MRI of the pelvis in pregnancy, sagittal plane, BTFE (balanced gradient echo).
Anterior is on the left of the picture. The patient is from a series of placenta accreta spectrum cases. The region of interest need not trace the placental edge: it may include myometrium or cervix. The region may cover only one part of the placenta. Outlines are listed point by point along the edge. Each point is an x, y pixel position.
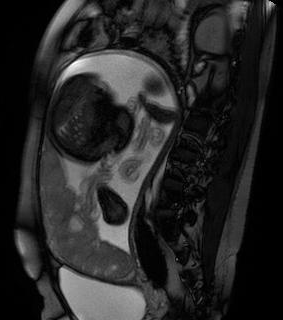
- From top to bottom the placenta accreta region of interest covers roughly 45% of the picture.
- It is at most about 30% as thick as it is long.
Placenta accreta region of interest: outline (46, 140) (57, 156) (65, 187) (71, 189) (73, 211) (96, 225) (101, 240) (128, 254) (134, 269) (131, 278) (107, 280) (87, 275) (57, 260) (48, 248) (38, 190) (38, 159).